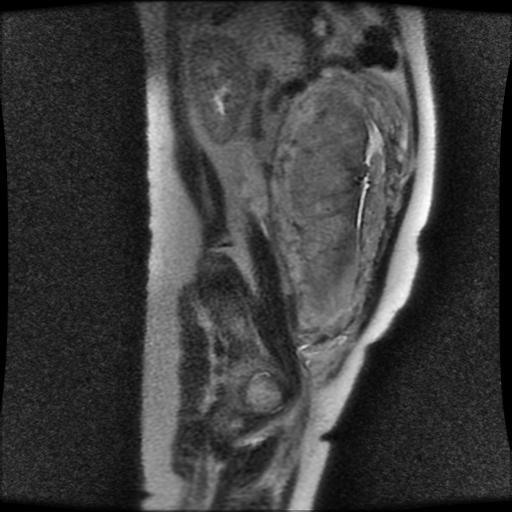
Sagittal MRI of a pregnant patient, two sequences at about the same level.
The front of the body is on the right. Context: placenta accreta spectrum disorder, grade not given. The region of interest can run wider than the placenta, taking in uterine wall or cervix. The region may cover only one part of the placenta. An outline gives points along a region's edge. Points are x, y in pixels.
Image 1, single-shot TSE: placenta accreta region of interest, outline 353,69 328,73 361,97 387,147 385,161 377,151 371,160 360,271 353,223 364,127 352,98 335,84 308,82 287,107 273,163 272,221 298,343 305,347 362,323 406,175 410,133 403,104 388,85.
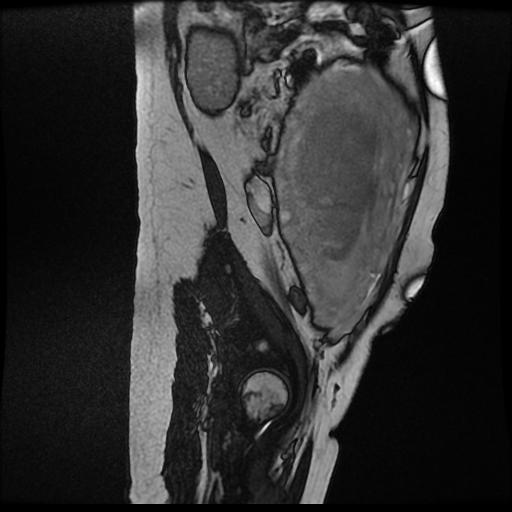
Image 2, BTFE (balanced gradient echo): region of interest, outline 345,57 317,72 290,104 272,171 280,233 313,322 330,326 325,334 331,344 351,334 380,296 418,180 410,176 418,140 412,104 364,61.